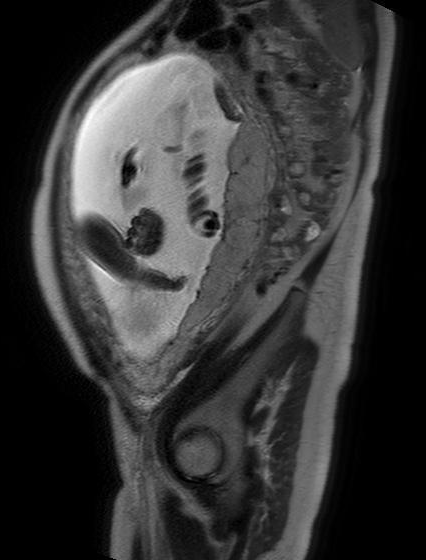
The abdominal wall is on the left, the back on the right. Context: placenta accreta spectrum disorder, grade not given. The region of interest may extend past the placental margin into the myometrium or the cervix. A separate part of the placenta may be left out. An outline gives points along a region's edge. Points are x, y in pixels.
Placental MRI, sagittal, single-shot TSE.
Position of the placental region of interest: outline (249, 116) (269, 134) (275, 177) (271, 230) (219, 325) (177, 372) (149, 391) (130, 383) (123, 361) (145, 362) (160, 355) (196, 299) (209, 259) (225, 234) (228, 157).
The region spans about 50% of the picture's height.